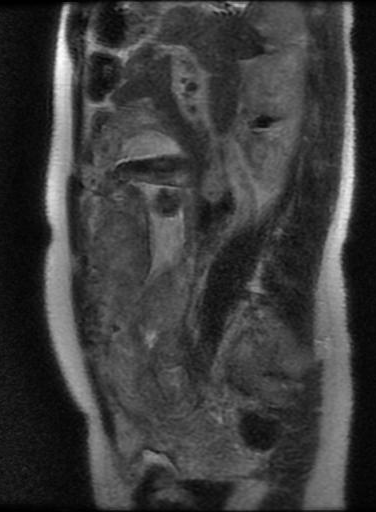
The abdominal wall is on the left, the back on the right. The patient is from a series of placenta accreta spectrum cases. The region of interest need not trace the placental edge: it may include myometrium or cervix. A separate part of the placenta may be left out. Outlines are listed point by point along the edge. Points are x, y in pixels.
Sagittal MRI of the gravid uterus, single-shot turbo spin echo (ssh-TSE).
Position of the placental region of interest: outline 88,171 129,191 142,212 145,237 141,268 126,301 116,343 131,396 153,419 166,423 187,421 226,405 215,431 187,449 164,450 148,441 121,405 96,356 84,311 81,178.
- The region spans about 55% of the picture's height.